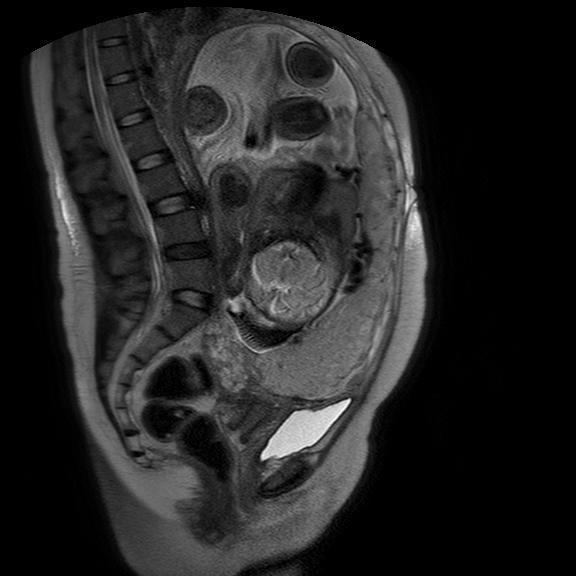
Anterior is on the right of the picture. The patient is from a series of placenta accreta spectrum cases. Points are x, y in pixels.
Placental MRI, sagittal, single-shot turbo spin echo (ssh-TSE).
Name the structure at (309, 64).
Fetal limb.
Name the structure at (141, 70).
Maternal vertebral body.
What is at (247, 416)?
Cervix.
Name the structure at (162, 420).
Rectum or sigmoid colon.
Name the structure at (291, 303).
Fetal brain.